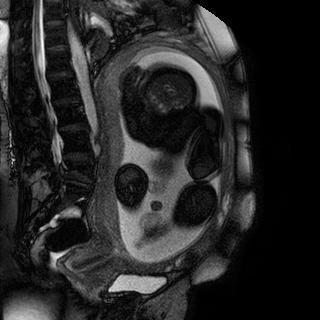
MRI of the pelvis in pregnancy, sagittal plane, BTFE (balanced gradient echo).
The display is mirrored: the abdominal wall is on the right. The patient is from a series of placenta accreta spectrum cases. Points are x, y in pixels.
Placenta: (112, 115).
Maternal vertebral body: (68, 115).
Fetal trunk: (171, 131).
Amniotic fluid: (137, 153), (165, 190) and (174, 236).
Rectum or sigmoid colon: (70, 232).
Pubic bone: (167, 299).